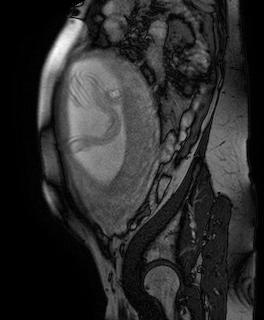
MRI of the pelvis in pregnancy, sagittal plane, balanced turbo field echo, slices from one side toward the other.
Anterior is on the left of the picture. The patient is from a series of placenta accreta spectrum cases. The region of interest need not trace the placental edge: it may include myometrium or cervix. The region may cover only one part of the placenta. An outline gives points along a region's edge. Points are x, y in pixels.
Image 1: region of interest for placenta accreta, outline (106, 50) (138, 68) (155, 102) (159, 125) (159, 158) (145, 200) (128, 220) (124, 235) (110, 237) (90, 214) (122, 168) (126, 155) (121, 82) (105, 62).
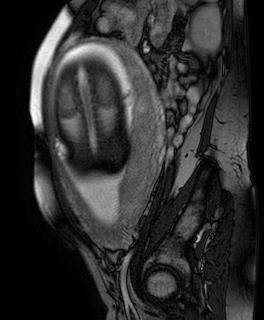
Image 2: region of interest, outline (119, 40) (128, 44) (152, 73) (163, 100) (165, 120) (165, 155) (138, 231) (126, 249) (120, 249) (117, 238) (119, 186) (133, 152) (138, 91) (116, 49).
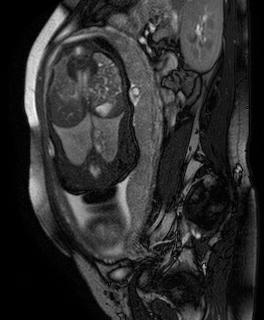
Image 3: region of interest, outline (109, 27) (138, 40) (158, 89) (163, 116) (162, 148) (152, 200) (139, 235) (127, 252) (126, 241) (133, 225) (127, 190) (143, 152) (134, 119) (141, 90) (109, 34).
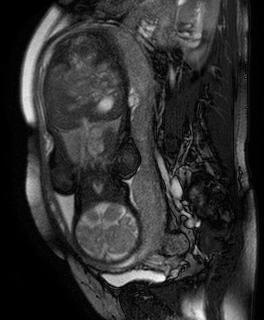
Image 4: region of interest, outline (107, 22) (119, 25) (135, 38) (146, 57) (154, 80) (152, 136) (160, 180) (168, 205) (168, 221) (161, 250) (152, 251) (141, 261) (138, 261) (138, 254) (143, 247) (145, 228) (133, 188) (141, 169) (143, 154) (133, 135) (133, 114) (140, 102) (122, 42).
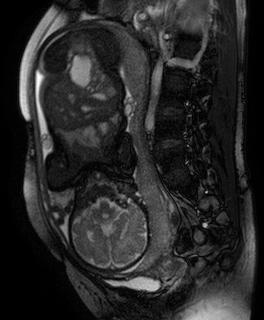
Image 5: region of interest, outline (103, 21) (127, 25) (147, 46) (152, 63) (144, 128) (157, 174) (181, 216) (172, 250) (175, 255) (184, 259) (184, 271) (180, 276) (170, 279) (134, 273) (145, 258) (152, 240) (150, 210) (138, 187) (139, 155) (130, 134) (130, 124) (137, 105) (126, 79) (120, 41) (101, 22).
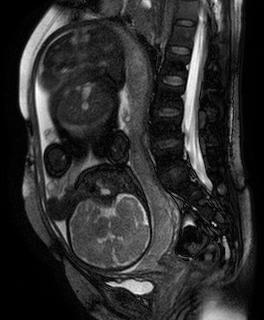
Image 6: region of interest, outline (115, 22) (143, 44) (153, 66) (151, 92) (140, 139) (150, 155) (159, 179) (178, 209) (180, 225) (173, 253) (187, 262) (186, 271) (180, 281) (155, 281) (134, 275) (135, 269) (153, 246) (155, 228) (150, 202) (131, 161) (129, 55) (126, 41).
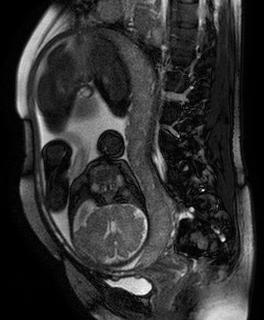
Image 7: region of interest, outline (98, 28) (110, 28) (132, 39) (143, 51) (157, 77) (152, 160) (172, 199) (175, 213) (175, 250) (188, 265) (186, 279) (170, 289) (160, 287) (135, 272) (136, 265) (149, 245) (151, 228) (146, 194) (128, 157) (129, 143) (125, 133) (133, 104) (133, 78) (124, 54) (113, 40) (99, 35).
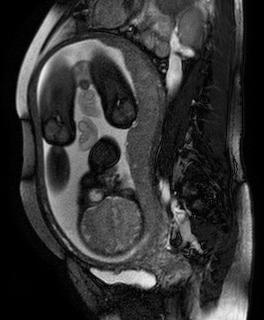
Image 8: region of interest, outline (98, 32) (109, 32) (137, 45) (149, 56) (162, 83) (165, 103) (154, 170) (167, 223) (163, 247) (188, 260) (188, 277) (161, 279) (153, 272) (131, 266) (147, 228) (127, 149) (127, 134) (139, 121) (140, 106) (122, 48) (105, 44).
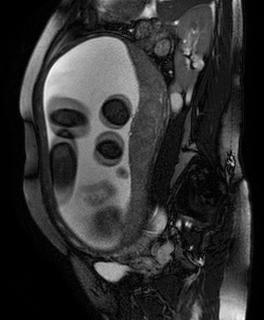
Image 9: region of interest, outline (130, 41) (152, 59) (160, 72) (168, 99) (168, 120) (151, 173) (142, 233) (147, 244) (138, 252) (125, 256) (113, 254) (121, 247) (130, 217) (132, 174) (129, 139) (141, 102) (140, 80) (129, 53).
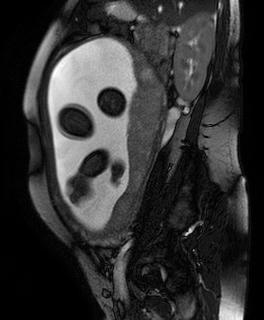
Image 10: region of interest, outline (127, 41) (138, 47) (154, 69) (167, 111) (143, 202) (132, 222) (129, 239) (110, 245) (98, 243) (90, 237) (102, 233) (114, 213) (116, 202) (128, 190) (132, 175) (127, 131) (132, 99) (139, 88) (139, 80).
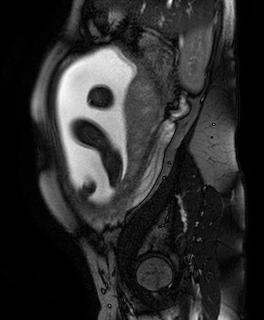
Image 11: region of interest, outline (139, 60) (151, 70) (159, 105) (163, 114) (174, 123) (174, 129) (164, 151) (162, 167) (146, 196) (124, 212) (122, 223) (106, 225) (99, 233) (78, 213) (70, 196) (76, 195) (90, 204) (108, 205) (122, 193) (122, 183) (130, 161) (126, 95) (138, 72).
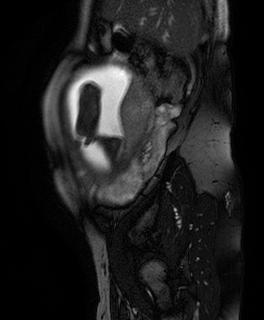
Image 12: region of interest, outline (135, 75) (146, 90) (155, 114) (159, 109) (165, 117) (174, 121) (177, 129) (167, 140) (160, 163) (141, 184) (128, 205) (107, 205) (91, 201) (81, 188) (76, 170) (83, 168) (95, 175) (108, 176) (122, 165) (129, 148) (122, 122) (122, 107).